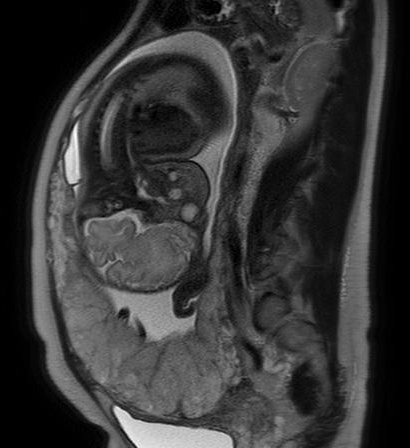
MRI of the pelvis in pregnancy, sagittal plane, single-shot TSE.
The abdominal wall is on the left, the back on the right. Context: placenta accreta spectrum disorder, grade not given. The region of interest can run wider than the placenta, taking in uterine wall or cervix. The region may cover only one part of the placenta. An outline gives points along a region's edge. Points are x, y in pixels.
Placenta accreta region of interest: outline 66,218 80,269 106,298 108,313 153,344 172,336 188,341 199,328 200,304 220,239 240,373 234,396 198,418 175,421 125,405 87,372 70,339 52,271 54,237.
- The region fills about 9% of the picture.